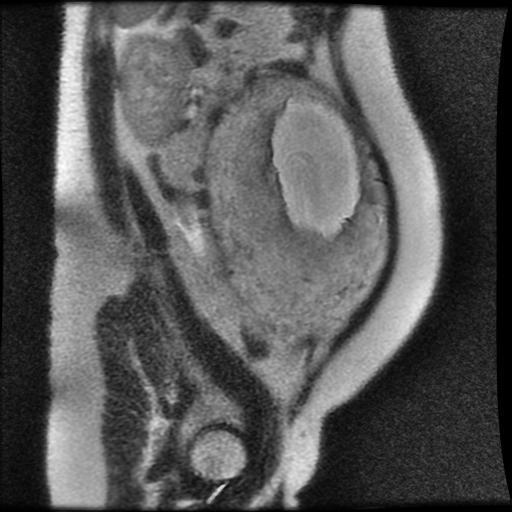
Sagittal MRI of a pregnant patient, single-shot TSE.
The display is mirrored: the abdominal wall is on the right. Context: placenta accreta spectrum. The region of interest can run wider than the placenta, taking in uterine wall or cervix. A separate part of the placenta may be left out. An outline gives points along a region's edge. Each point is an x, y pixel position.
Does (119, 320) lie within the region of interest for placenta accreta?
No, it lies outside the region.
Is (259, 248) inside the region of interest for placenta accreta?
Yes, it lies within the region.
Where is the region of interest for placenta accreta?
Region of interest for placenta accreta: outline 295,79 253,85 227,111 209,145 210,190 223,254 245,297 270,326 307,335 328,332 363,300 385,250 387,213 376,163 352,127 352,209 332,237 306,237 291,223 280,199 273,122 288,94 325,100.